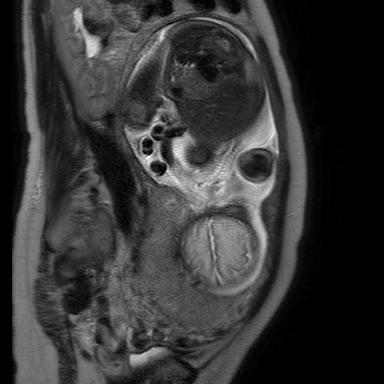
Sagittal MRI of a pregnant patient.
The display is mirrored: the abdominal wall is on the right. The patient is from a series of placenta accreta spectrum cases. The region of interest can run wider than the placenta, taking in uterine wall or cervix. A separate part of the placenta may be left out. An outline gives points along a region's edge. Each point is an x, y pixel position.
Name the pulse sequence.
Single-shot fast spin echo.
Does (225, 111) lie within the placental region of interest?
No, it is outside.
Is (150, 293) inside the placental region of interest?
Yes.
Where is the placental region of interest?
Placental region of interest: outline 160,186 148,189 145,228 129,268 128,301 153,327 191,339 215,336 244,317 254,289 223,301 193,287 181,274 174,254 181,194.